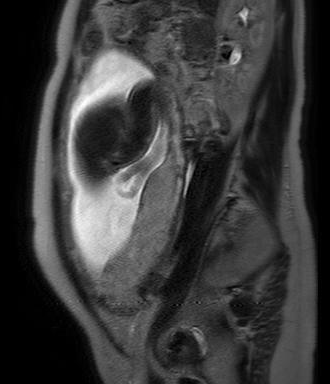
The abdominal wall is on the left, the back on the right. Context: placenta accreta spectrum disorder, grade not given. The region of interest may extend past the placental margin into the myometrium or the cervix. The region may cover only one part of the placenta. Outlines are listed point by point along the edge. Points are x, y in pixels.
Sagittal MRI of a pregnant patient, single-shot turbo spin echo.
Placental region of interest: outline 166,159 181,160 186,167 173,227 153,276 138,287 142,300 134,308 118,310 100,299 102,273 128,247 143,188.
The region fills about 5% of the picture. From top to bottom the region covers roughly 40% of the picture.